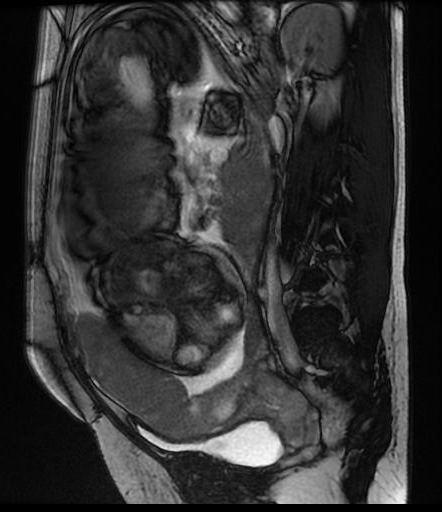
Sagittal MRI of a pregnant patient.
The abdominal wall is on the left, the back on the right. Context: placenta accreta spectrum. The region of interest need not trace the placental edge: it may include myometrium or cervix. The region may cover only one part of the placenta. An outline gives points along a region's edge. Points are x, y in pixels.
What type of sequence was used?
Balanced steady-state free precession.
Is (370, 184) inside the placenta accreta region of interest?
No.
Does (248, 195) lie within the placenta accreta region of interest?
Yes, it is inside.
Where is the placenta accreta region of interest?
Placenta accreta region of interest: outline 248,115 259,122 273,163 258,298 279,370 316,417 314,437 301,447 264,421 245,421 201,442 161,436 101,390 79,340 81,316 88,313 150,365 178,379 188,395 227,381 243,356 247,309 244,273 221,225 222,198 226,168.